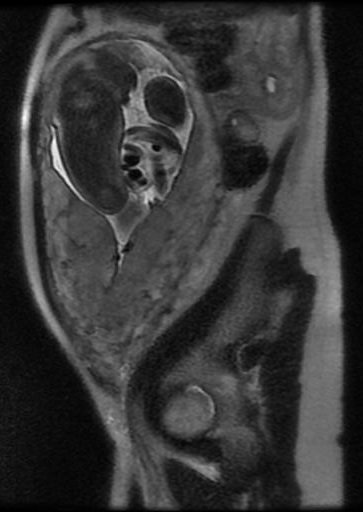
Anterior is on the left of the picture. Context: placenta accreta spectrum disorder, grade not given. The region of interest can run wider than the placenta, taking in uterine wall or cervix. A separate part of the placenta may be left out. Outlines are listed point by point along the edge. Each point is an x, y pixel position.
Sagittal MRI of the gravid uterus, single-shot TSE.
- The region of interest for placenta accreta takes up about 11% of the picture's area.
Position of the region of interest for placenta accreta: outline 192,86 204,97 215,129 222,191 213,220 142,341 120,355 102,352 80,331 53,285 37,202 39,177 45,166 53,170 107,221 119,277 134,230 169,195 185,163 196,124.